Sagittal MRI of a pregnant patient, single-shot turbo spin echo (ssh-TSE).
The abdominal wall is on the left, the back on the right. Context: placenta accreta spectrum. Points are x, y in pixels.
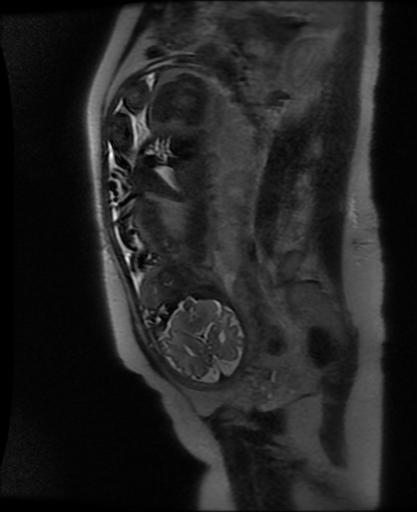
Maternal bowel: (170, 34) and (286, 61).
Placenta: (220, 120) and (239, 210).
Amniotic fluid: (142, 176).
Fetal trunk: (166, 246).
Rectum or sigmoid colon: (324, 350).
Subcutaneous fat: (361, 410).
Hip or thigh muscle: (254, 469).